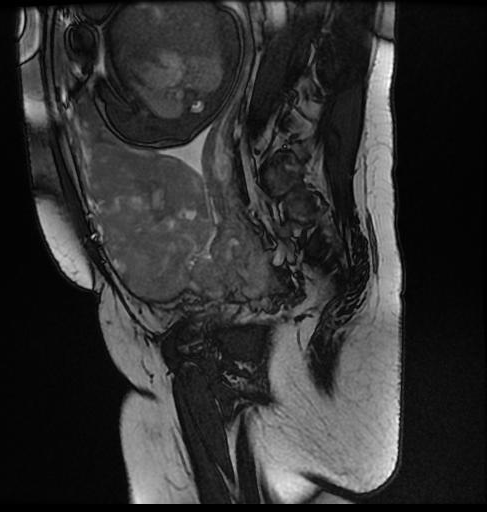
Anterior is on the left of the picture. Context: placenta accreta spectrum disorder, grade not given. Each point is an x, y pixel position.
Sagittal MRI of a pregnant patient, balanced turbo field echo.
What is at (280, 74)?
Iliopsoas muscle.
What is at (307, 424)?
Subcutaneous fat.
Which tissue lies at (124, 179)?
Placenta.
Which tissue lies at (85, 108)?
Myometrium.
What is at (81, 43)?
Maternal bowel.